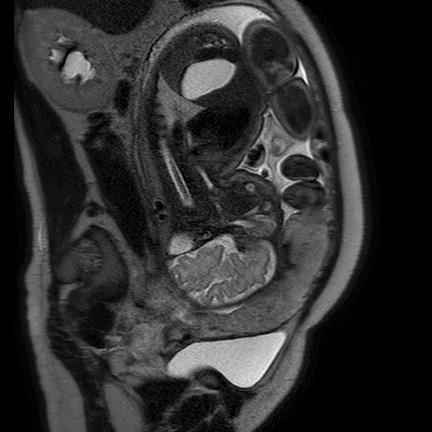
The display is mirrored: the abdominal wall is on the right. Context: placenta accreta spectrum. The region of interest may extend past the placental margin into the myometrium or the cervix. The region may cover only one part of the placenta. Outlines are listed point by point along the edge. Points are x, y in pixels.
MRI of the pelvis in pregnancy, sagittal plane, single-shot fast spin echo.
- The placental region of interest takes up about 4% of the picture's area.
Position of the placental region of interest: outline 315,210 299,212 291,218 283,237 279,276 264,292 227,314 191,315 192,323 202,334 259,333 281,324 302,304 315,289 329,258 336,225.